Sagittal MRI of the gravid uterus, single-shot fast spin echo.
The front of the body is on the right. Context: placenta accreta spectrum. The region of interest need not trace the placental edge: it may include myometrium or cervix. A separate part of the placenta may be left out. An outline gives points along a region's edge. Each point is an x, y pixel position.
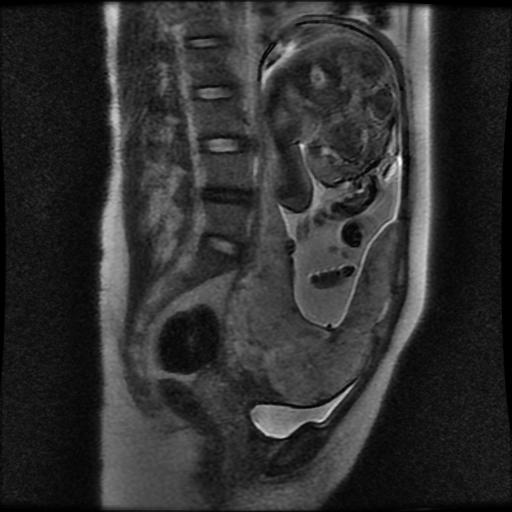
{"region of interest for placenta accreta": "outline (257, 122) (261, 158) (249, 248) (231, 290) (220, 363) (203, 377) (205, 404) (224, 425) (262, 403) (321, 404) (363, 370) (384, 332) (404, 237) (399, 222) (373, 242) (343, 321) (328, 329) (309, 323) (295, 302) (287, 239)"}
The region fills about 9% of the picture.